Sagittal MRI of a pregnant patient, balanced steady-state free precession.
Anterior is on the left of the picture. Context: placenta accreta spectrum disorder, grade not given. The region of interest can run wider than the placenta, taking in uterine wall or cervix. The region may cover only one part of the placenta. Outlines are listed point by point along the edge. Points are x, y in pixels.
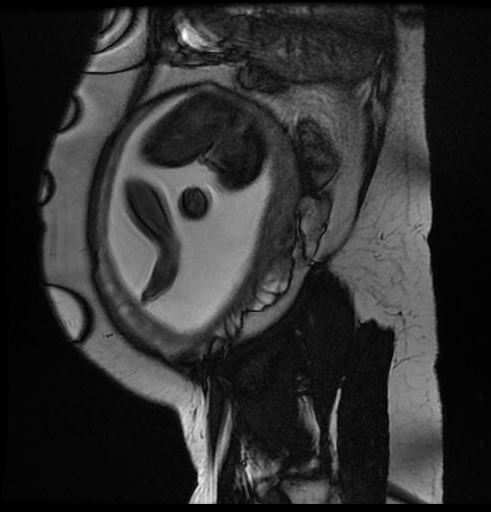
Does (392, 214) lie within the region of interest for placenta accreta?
No, it lies outside the region.
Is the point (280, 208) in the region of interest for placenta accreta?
Yes, it lies within the region.
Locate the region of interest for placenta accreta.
Region of interest for placenta accreta: outline 145,108 123,141 108,207 106,229 110,258 122,285 148,317 168,328 188,333 200,333 210,329 250,278 261,245 274,175 272,138 263,111 267,112 284,138 292,164 295,201 288,238 281,255 255,286 240,314 230,325 208,341 180,350 166,347 153,340 126,320 105,289 100,266 97,218 104,174 120,133 132,115.